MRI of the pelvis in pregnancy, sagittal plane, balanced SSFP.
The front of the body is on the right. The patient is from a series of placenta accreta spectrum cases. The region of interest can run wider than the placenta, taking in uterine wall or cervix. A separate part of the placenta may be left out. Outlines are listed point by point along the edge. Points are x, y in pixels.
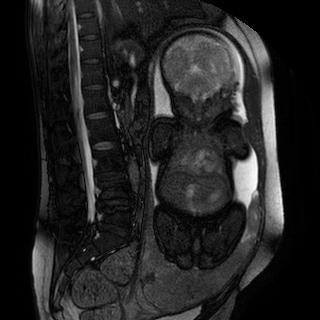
Placenta accreta region of interest: outline 146,170 141,252 129,301 138,314 160,316 194,306 218,294 244,263 256,240 262,202 257,189 253,197 247,234 234,257 224,267 200,271 183,270 166,262 154,242 152,201.
The region spans about 45% of the picture's height.